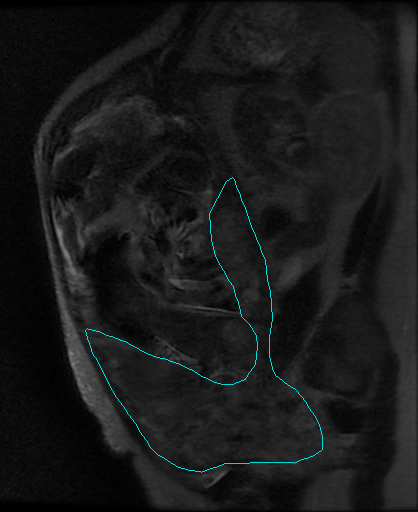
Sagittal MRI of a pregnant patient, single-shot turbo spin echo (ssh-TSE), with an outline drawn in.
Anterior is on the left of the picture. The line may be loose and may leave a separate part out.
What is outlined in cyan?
The region of interest for placenta accreta. It spans about 55% of the picture's height. It takes up about 11% of the picture's area.